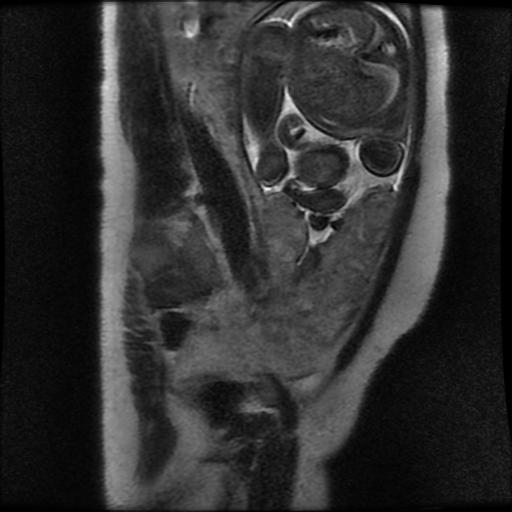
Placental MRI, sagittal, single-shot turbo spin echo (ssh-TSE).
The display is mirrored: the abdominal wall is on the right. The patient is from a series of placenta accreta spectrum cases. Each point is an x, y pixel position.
Position of the paraspinal muscle: (154, 111).
Position of the placenta: (279, 248).
Position of the subcutaneous fat: (397, 313).
Position of the hip bone: (219, 398).
Position of the hip or thigh muscle: (273, 474).
Position of the gluteal muscle: (203, 478).